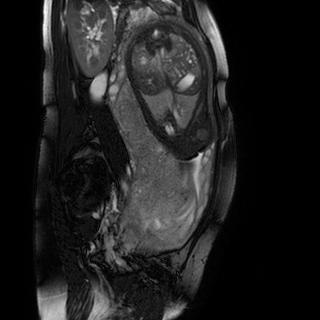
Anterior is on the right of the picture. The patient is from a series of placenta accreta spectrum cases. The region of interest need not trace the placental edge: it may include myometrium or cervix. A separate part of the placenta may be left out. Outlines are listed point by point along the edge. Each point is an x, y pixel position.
MRI of the pelvis in pregnancy, sagittal plane, BTFE (balanced gradient echo).
The region of interest for placenta accreta is at most about 35% as thick as it is long. From top to bottom the region covers roughly 60% of the picture.
{"region of interest for placenta accreta": "outline (118, 64) (114, 64) (108, 79) (108, 98) (129, 151) (132, 180) (119, 215) (117, 248) (121, 253) (150, 257) (172, 251) (188, 240) (199, 216) (187, 167) (175, 163) (152, 139)"}